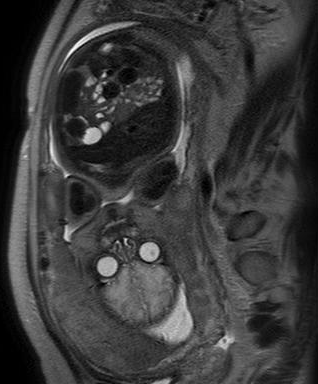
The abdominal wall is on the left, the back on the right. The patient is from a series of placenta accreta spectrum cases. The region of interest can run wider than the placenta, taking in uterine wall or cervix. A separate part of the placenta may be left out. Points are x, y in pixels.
Placental MRI, sagittal.
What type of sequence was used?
Single-shot fast spin echo.
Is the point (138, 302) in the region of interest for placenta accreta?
No, it lies outside the region.
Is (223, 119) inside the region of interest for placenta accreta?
No.
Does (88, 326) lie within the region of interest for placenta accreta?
Yes.